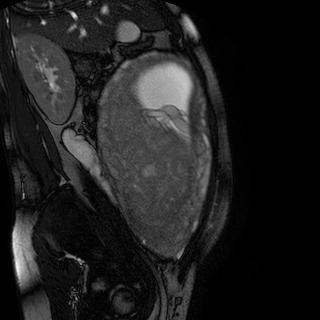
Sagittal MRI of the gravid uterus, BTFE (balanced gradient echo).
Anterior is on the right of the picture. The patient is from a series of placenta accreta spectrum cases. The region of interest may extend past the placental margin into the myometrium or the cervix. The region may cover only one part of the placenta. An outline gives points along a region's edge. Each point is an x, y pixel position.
The placenta accreta region of interest spans about 65% of the picture's height.
Placenta accreta region of interest: outline 160,52 143,53 118,66 107,82 97,110 96,151 133,233 147,249 174,259 181,256 198,221 210,176 211,145 208,113 196,76 189,104 190,143 174,132 152,127 142,115 130,81 158,63 173,61 186,66 178,55.